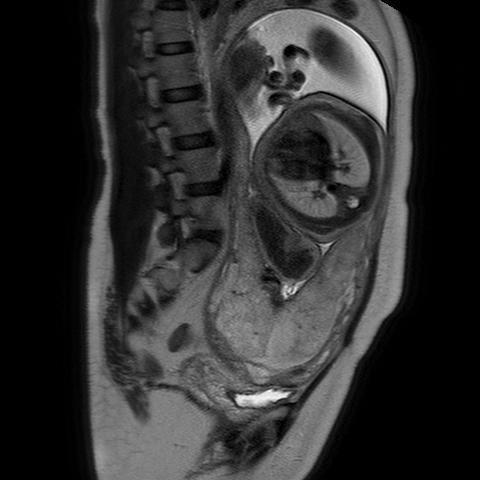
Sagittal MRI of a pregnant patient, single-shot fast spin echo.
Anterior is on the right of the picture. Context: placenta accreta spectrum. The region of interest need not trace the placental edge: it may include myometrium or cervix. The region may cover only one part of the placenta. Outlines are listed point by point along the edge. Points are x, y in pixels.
The placental region of interest fills about 9% of the picture.
Position of the placental region of interest: outline 227,101 230,240 205,309 212,339 230,366 206,355 184,365 184,384 203,395 286,386 314,375 348,324 377,234 373,215 338,240 312,277 283,301 248,230 247,142.